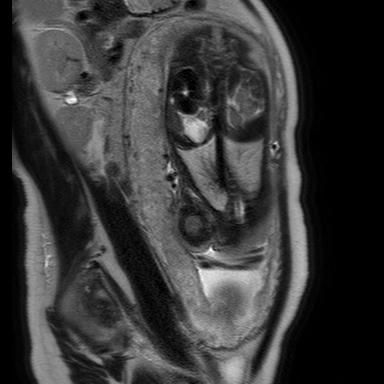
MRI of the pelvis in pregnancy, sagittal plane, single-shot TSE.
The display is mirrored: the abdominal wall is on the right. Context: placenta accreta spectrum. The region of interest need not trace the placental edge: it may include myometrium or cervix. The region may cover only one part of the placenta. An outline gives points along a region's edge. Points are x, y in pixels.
Placental region of interest: outline 189,17 166,17 145,29 140,38 128,62 123,91 124,136 133,201 156,260 191,331 202,345 211,346 209,310 192,260 177,241 170,218 160,111 166,45 203,21.
Measurements: The region fills about 8% of the picture. It spans about 85% of the picture's height.